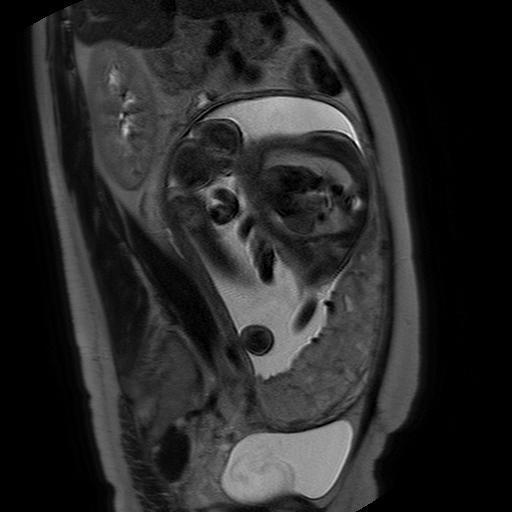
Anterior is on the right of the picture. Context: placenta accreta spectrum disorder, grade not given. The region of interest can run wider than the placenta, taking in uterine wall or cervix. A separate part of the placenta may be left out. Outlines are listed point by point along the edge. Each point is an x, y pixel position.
Sagittal MRI of a pregnant patient, single-shot fast spin echo.
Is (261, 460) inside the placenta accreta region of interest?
No.
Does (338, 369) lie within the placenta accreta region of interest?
Yes, it is inside.
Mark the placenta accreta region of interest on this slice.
Placenta accreta region of interest: outline (375, 215) (367, 238) (354, 252) (353, 265) (335, 284) (330, 315) (319, 337) (295, 358) (293, 369) (285, 376) (255, 378) (261, 419) (274, 429) (306, 429) (329, 422) (352, 404) (369, 376) (384, 302).